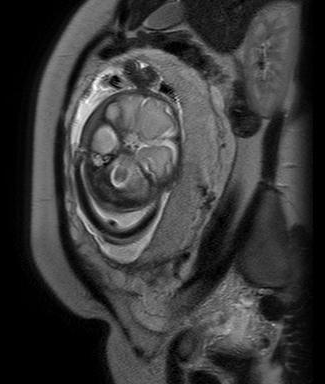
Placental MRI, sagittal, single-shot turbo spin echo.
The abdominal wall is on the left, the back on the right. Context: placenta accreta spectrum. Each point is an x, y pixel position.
Position of the maternal bowel: (225, 31).
Position of the maternal kidney: (272, 75).
Position of the fetal brain: (136, 122).
Position of the placenta: (175, 222).